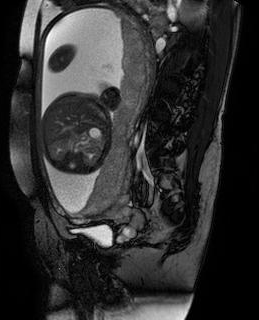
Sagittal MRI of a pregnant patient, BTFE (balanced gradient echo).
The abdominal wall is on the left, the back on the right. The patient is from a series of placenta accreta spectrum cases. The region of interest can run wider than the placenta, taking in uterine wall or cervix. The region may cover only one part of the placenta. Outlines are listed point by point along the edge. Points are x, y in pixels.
From top to bottom the region of interest for placenta accreta covers roughly 65% of the picture.
Position of the region of interest for placenta accreta: outline 128,11 148,26 156,62 152,91 130,142 131,174 124,188 125,203 134,208 127,216 84,226 69,219 89,203 95,180 112,153 114,118 123,99 125,73 122,16.